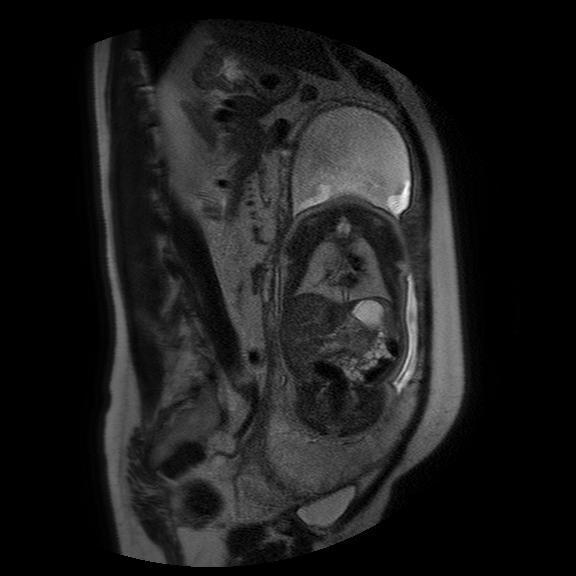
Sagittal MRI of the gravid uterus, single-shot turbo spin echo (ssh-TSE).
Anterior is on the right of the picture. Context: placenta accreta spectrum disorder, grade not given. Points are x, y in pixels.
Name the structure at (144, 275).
Paraspinal muscle.
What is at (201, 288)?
Iliopsoas muscle.
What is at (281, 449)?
Placenta.
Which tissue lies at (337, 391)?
Fetal limb.
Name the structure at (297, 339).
Fetal trunk.